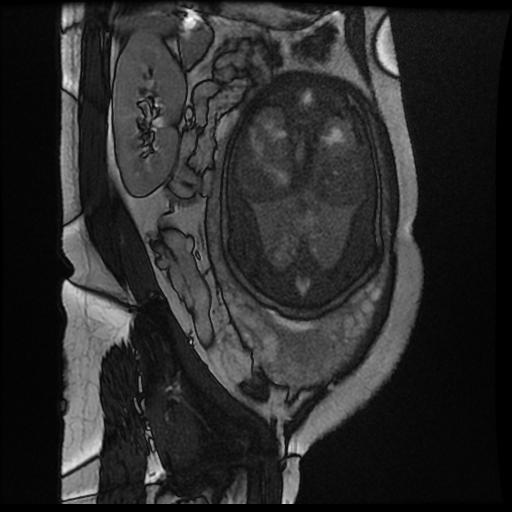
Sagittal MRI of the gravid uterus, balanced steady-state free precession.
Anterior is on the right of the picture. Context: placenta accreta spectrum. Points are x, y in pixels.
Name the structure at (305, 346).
Placenta.
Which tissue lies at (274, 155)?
Fetal brain.
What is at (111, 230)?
Iliopsoas muscle.